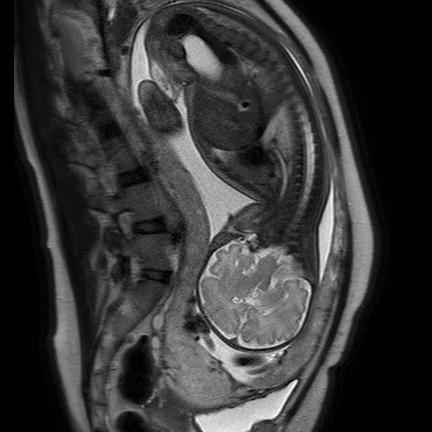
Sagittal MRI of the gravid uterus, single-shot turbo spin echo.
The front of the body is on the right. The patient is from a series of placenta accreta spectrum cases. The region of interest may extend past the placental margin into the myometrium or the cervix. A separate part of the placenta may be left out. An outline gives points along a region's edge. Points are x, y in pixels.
The placenta accreta region of interest spans about 70% of the picture's height. It fills about 7% of the picture.
Placenta accreta region of interest: outline 142,127 148,150 180,212 182,251 177,281 157,315 152,332 154,386 145,415 181,419 268,391 299,371 322,333 335,298 335,270 330,259 307,326 281,363 253,382 232,382 198,347 183,324 207,242 207,215 183,166.